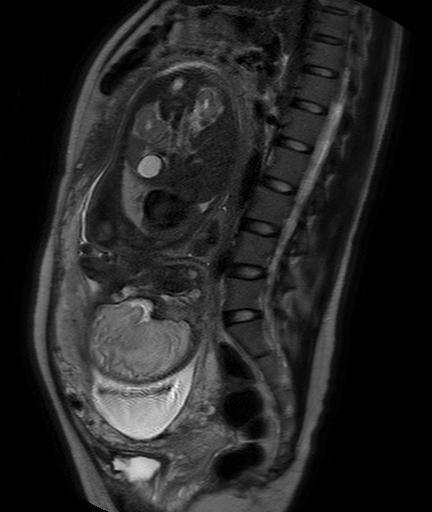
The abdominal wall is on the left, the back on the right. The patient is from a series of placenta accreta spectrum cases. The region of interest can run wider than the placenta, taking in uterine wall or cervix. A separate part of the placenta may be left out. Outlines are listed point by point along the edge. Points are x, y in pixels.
MRI of the pelvis in pregnancy, sagittal plane, single-shot fast spin echo.
Position of the placental region of interest: outline 80,208 80,267 91,376 88,398 69,379 55,336 62,236.
- From top to bottom the region covers roughly 35% of the picture.
- It is at most about 15% as thick as it is long.